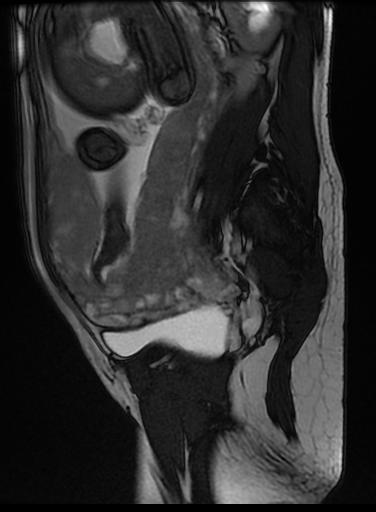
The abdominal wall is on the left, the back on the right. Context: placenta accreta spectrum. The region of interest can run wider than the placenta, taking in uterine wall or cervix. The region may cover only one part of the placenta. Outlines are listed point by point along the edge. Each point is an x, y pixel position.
Sagittal MRI of a pregnant patient, BTFE (balanced gradient echo).
- From top to bottom the region of interest for placenta accreta covers roughly 60% of the picture.
Region of interest for placenta accreta: outline 197,31 217,68 218,88 190,180 188,211 208,263 202,294 185,311 132,326 102,325 87,317 50,257 44,176 63,156 80,170 99,211 89,270 96,289 103,290 113,271 133,258 148,159 165,120 196,95 199,66 190,36.